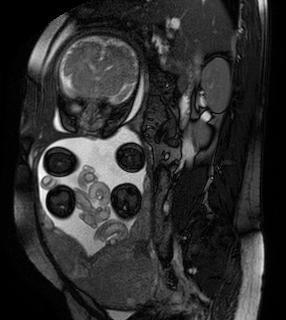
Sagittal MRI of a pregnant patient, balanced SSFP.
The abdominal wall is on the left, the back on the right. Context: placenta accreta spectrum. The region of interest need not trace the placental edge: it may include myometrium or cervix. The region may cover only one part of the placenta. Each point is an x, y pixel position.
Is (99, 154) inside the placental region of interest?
No, it is outside.
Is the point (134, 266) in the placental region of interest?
Yes, it lies within the region.